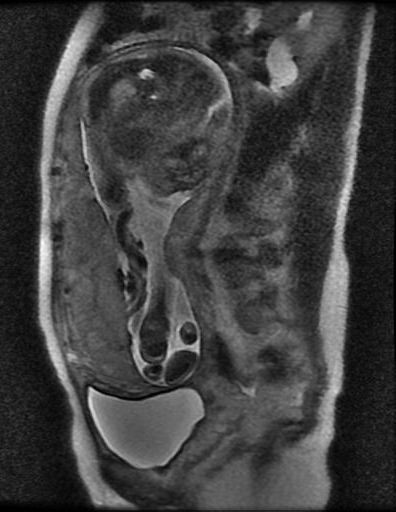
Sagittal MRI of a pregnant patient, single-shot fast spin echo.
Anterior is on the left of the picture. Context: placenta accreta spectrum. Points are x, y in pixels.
Position of the fetal trunk: (168, 66) and (110, 123).
Position of the placenta: (112, 327).
Position of the myometrium: (125, 381).
Position of the maternal bladder: (160, 421).
Position of the gluteal muscle: (293, 480).